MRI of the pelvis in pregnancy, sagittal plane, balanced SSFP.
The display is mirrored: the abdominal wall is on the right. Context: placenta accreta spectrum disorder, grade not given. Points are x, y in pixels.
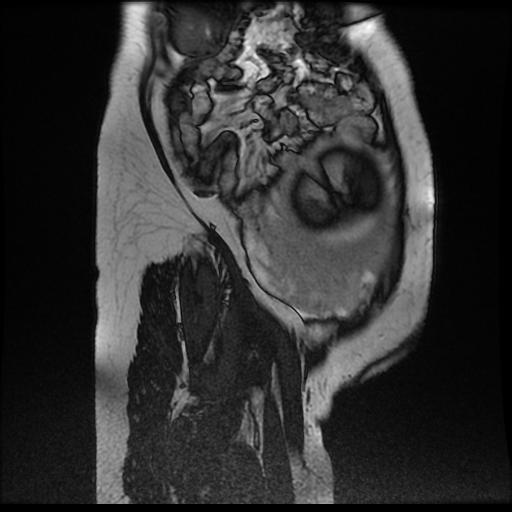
Position of the subcutaneous fat: (128, 135) and (117, 339).
Position of the fetal limb: (365, 191).
Position of the placenta: (383, 230) and (322, 266).
Position of the hip or thigh muscle: (277, 446).
Position of the gluteal muscle: (198, 450).